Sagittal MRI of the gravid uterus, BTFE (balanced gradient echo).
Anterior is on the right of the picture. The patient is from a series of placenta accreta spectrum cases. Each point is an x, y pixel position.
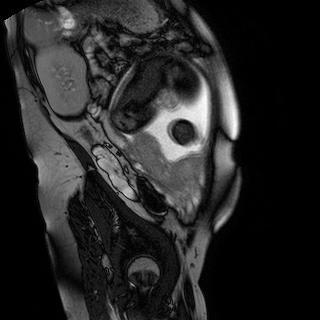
{"maternal liver": "(136, 21)", "fetal limb": "(173, 72) and (183, 131)", "maternal bowel": "(152, 202)", "subcutaneous fat": "(63, 230)"}